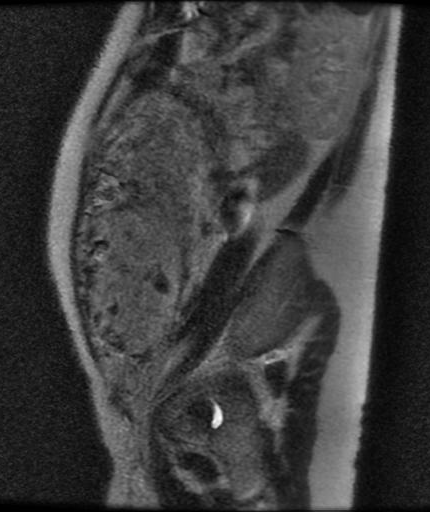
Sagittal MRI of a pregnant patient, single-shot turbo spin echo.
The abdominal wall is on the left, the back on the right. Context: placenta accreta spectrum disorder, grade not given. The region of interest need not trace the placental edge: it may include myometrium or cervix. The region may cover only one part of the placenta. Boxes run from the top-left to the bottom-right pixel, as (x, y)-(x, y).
{"placental region of interest": "box (79, 87)-(227, 353)"}
The region fills about 14% of the picture. It is at most about 50% as thick as it is long.